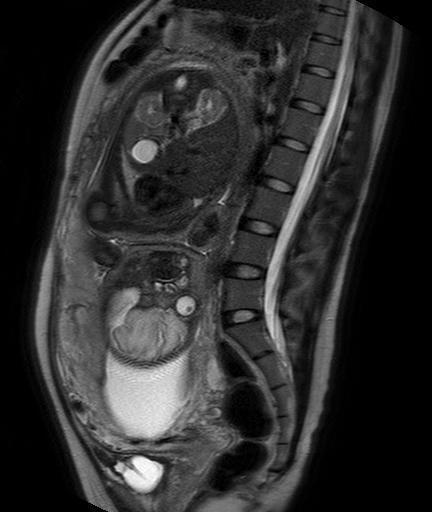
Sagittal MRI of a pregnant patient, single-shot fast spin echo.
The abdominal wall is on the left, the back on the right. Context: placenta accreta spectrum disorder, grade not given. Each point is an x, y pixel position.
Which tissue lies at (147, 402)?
Amniotic fluid.
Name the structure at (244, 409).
Rectum or sigmoid colon.
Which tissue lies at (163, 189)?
Fetal trunk.